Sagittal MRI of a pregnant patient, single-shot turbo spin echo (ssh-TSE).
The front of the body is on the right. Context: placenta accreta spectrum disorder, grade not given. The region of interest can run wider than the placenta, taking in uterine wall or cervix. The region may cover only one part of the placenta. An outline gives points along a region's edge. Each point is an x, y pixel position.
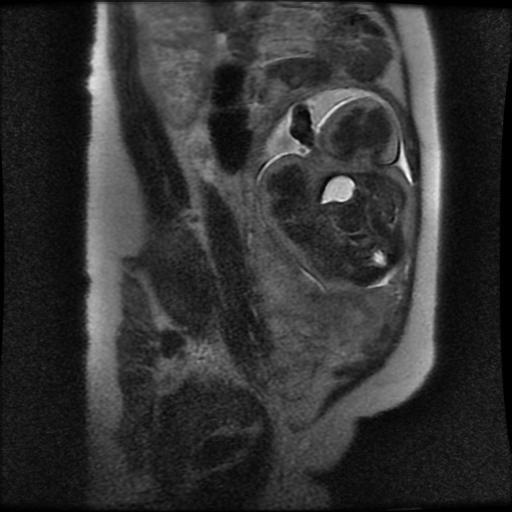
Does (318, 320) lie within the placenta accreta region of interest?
Yes, it is inside.
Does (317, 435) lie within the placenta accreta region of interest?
No.
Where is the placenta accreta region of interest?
Placenta accreta region of interest: outline (247, 212) (248, 259) (268, 340) (269, 374) (285, 390) (319, 391) (337, 368) (365, 358) (387, 338) (400, 283) (323, 290).